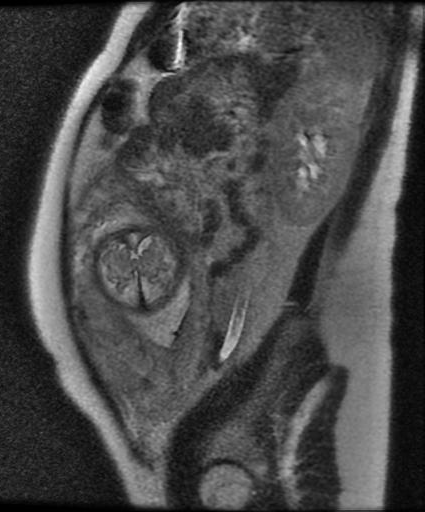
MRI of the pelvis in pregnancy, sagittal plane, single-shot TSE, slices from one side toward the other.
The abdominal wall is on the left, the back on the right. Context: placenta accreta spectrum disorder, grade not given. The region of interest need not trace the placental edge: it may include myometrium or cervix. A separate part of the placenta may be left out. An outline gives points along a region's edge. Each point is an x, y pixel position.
Image 1: placental region of interest, outline (77, 274) (89, 278) (108, 303) (163, 347) (181, 324) (195, 287) (209, 278) (203, 373) (170, 420) (143, 417) (96, 367) (77, 331) (72, 303) (72, 280).
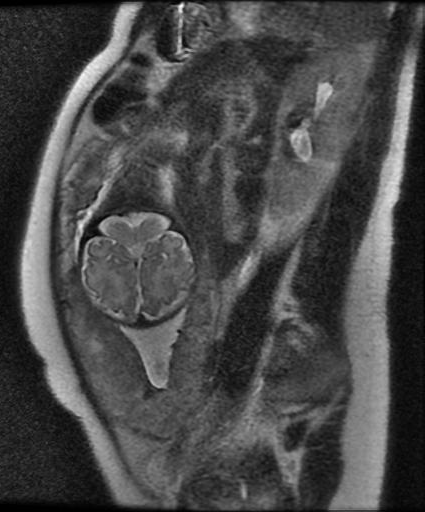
Image 2: region of interest, outline (202, 256) (219, 299) (202, 402) (165, 440) (141, 435) (99, 409) (69, 337) (61, 282) (72, 266) (83, 298) (121, 331) (151, 386) (164, 391).
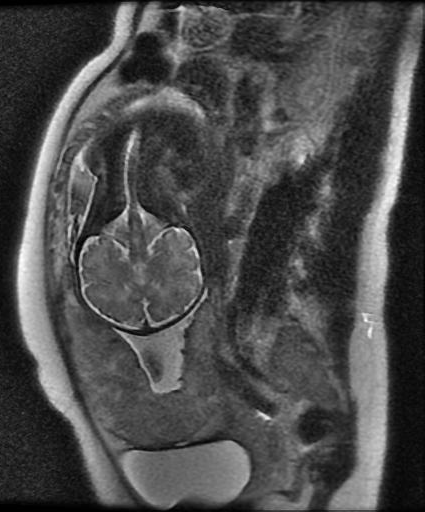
Image 3: region of interest, outline (66, 268) (73, 295) (128, 344) (149, 389) (164, 395) (180, 390) (189, 329) (212, 302) (217, 366) (248, 409) (249, 428) (161, 446) (130, 444) (106, 429) (71, 371) (57, 327) (56, 279).
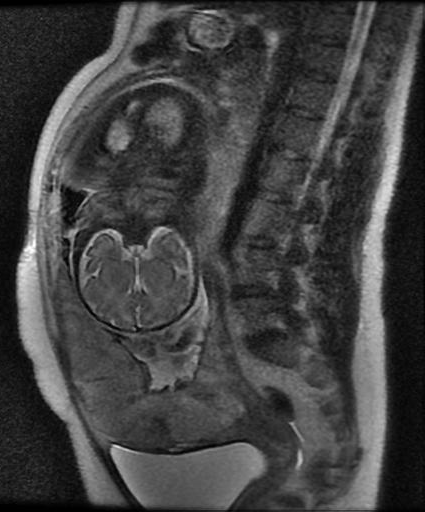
Image 4: region of interest, outline (59, 261) (86, 313) (139, 361) (150, 390) (181, 390) (192, 380) (218, 314) (243, 379) (293, 430) (287, 449) (241, 441) (183, 451) (143, 449) (97, 433) (62, 353) (52, 277).
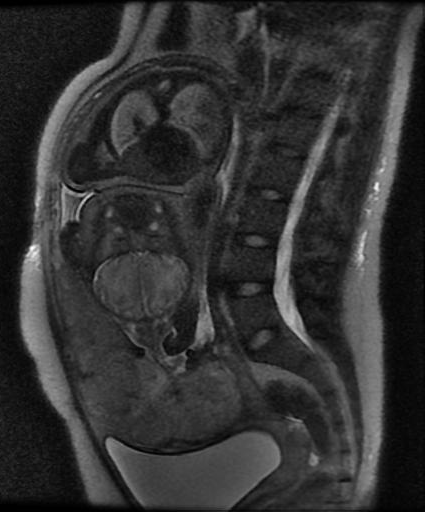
Image 5: region of interest, outline (57, 254) (170, 381) (203, 362) (235, 357) (249, 370) (255, 401) (228, 429) (194, 444) (147, 447) (109, 431) (88, 413) (69, 363) (51, 275).
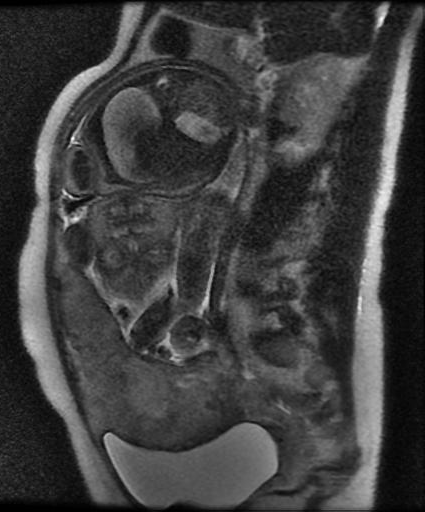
Image 6: region of interest, outline (60, 265) (88, 281) (138, 355) (170, 365) (203, 354) (228, 358) (241, 375) (246, 417) (189, 448) (153, 447) (113, 430) (77, 387) (55, 318).
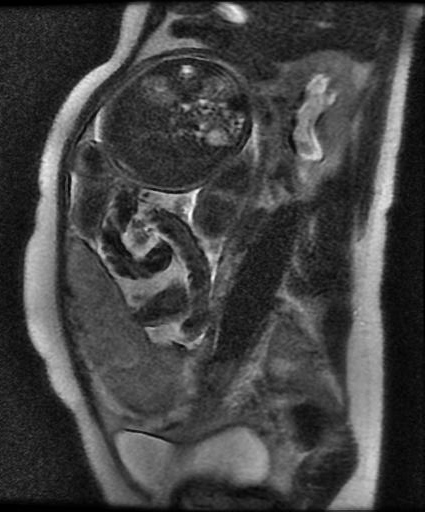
Image 7: region of interest, outline (71, 232) (117, 287) (149, 342) (190, 353) (197, 381) (187, 418) (140, 420) (104, 408) (90, 392) (62, 301) (62, 257).
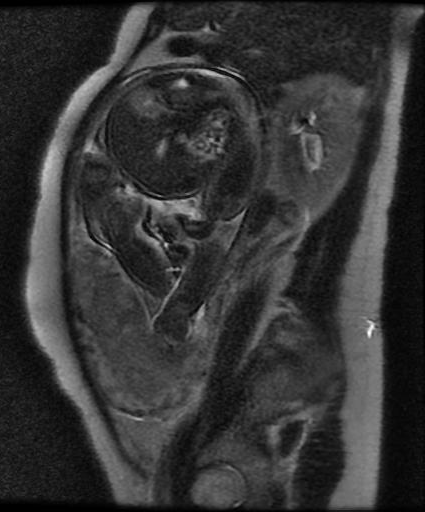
Image 8: region of interest, outline (88, 236) (146, 303) (152, 338) (180, 346) (197, 333) (210, 341) (202, 390) (187, 411) (139, 417) (115, 408) (93, 381) (75, 339) (68, 297) (69, 260).
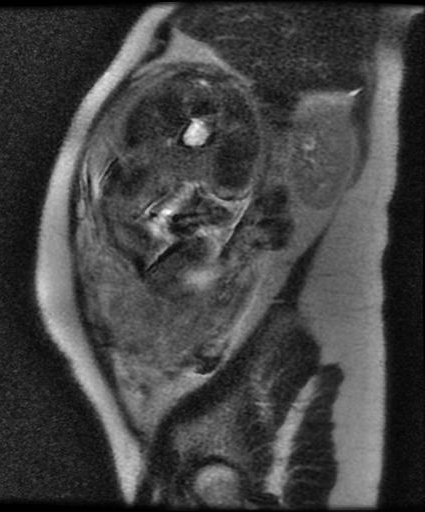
Image 9: region of interest, outline (87, 233) (124, 257) (153, 295) (178, 299) (226, 286) (232, 316) (209, 345) (167, 371) (105, 347) (87, 321) (78, 290) (75, 255).